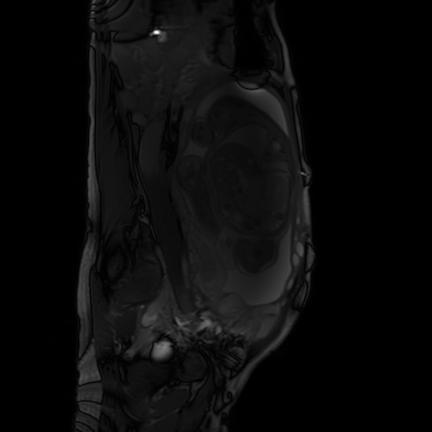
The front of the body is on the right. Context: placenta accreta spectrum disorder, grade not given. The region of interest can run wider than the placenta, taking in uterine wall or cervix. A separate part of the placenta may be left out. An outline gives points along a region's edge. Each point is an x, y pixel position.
Placental MRI, sagittal, BTFE (balanced gradient echo).
At its thickest the region of interest for placenta accreta measures about 20% of its long extent. It takes up about 2% of the picture's area.
Region of interest for placenta accreta: outline 182,215 188,240 195,303 210,309 235,333 259,339 282,316 286,307 285,295 273,302 256,306 247,305 241,296 226,295 221,287 226,274 211,243 189,218.